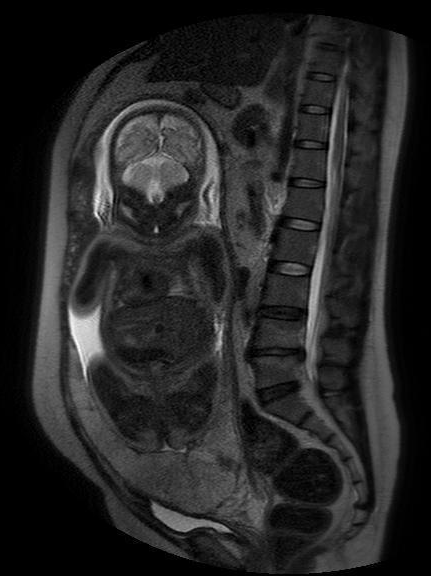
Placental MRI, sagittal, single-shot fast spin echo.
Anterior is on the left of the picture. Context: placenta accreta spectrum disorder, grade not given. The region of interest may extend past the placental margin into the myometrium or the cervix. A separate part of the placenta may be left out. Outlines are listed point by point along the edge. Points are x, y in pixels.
- The region of interest for placenta accreta takes up about 5% of the picture's area.
- From top to bottom the region covers roughly 35% of the picture.
Position of the region of interest for placenta accreta: outline (230, 335) (243, 447) (251, 475) (261, 485) (264, 495) (259, 515) (249, 523) (233, 523) (173, 508) (131, 486) (87, 434) (68, 393) (66, 379) (69, 338) (99, 414) (121, 444) (145, 454) (185, 452) (207, 434) (213, 419) (228, 366).